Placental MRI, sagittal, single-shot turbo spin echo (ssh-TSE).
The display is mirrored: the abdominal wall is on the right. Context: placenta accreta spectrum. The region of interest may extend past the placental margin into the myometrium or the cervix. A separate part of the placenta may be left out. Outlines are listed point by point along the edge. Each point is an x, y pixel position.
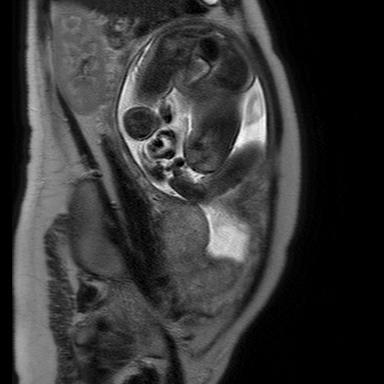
Placental region of interest: outline 180,199 162,202 153,230 160,273 169,312 200,318 227,304 254,271 210,257 204,248 208,239 204,217 192,202.
The region spans about 30% of the picture's height. It is at most about 50% as thick as it is long.